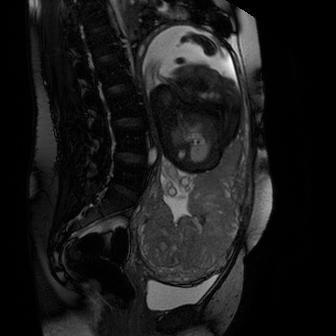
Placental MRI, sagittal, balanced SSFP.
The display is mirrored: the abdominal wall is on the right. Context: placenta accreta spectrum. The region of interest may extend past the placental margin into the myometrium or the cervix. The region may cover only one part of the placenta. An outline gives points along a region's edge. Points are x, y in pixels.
Measurements: The placenta accreta region of interest spans about 45% of the picture's height.
Placenta accreta region of interest: outline 240,139 225,160 198,177 188,203 194,216 179,218 175,226 154,166 133,215 130,276 137,279 148,275 166,284 189,284 217,272 245,223 239,211 249,165 247,148.